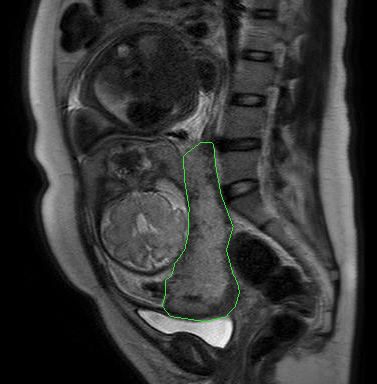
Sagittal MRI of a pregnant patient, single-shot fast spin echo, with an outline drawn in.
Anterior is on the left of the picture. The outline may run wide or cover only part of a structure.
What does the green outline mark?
The placental region of interest. It is at most about 35% as thick as it is long. From top to bottom the region covers roughly 45% of the picture.